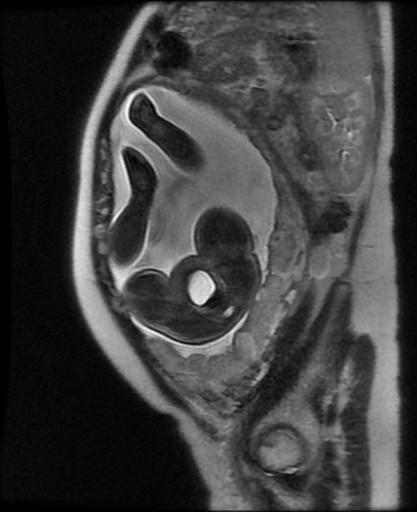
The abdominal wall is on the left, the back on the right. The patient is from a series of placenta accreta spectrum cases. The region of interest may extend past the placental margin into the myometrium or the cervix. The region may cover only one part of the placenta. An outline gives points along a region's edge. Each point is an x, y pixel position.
Sagittal MRI of a pregnant patient, single-shot fast spin echo.
- The region of interest for placenta accreta takes up about 5% of the picture's area.
- It is at most about 20% as thick as it is long.
Region of interest for placenta accreta: outline 280,169 289,172 287,178 301,203 305,272 299,295 258,381 233,413 215,415 184,395 137,343 142,337 161,339 183,358 214,359 232,351 268,278 268,253 280,224.